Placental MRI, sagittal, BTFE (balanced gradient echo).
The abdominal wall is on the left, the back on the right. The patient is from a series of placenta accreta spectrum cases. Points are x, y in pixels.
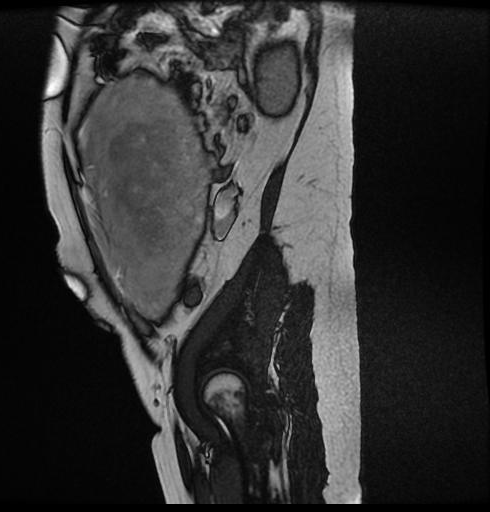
Position of the maternal bowel: (232, 44).
Position of the subcutaneous fat: (332, 96), (311, 161), (313, 233) and (342, 300).
Position of the placenta: (174, 188).
Position of the gluteal muscle: (261, 425).